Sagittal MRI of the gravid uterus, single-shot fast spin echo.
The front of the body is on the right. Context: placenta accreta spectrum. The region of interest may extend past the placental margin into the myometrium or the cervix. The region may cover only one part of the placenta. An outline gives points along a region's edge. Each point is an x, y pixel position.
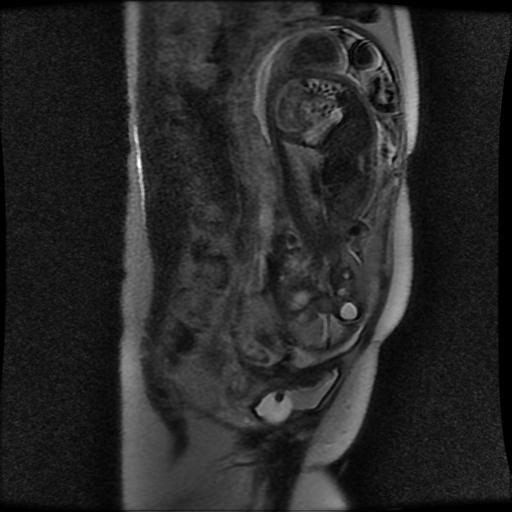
Position of the region of interest for placenta accreta: outline (251, 72) (234, 87) (232, 138) (252, 202) (252, 238) (221, 336) (223, 393) (236, 403) (258, 397) (268, 385) (263, 374) (290, 355) (263, 286) (265, 250) (278, 208) (278, 192) (275, 159) (250, 108).
- The region takes up about 4% of the picture's area.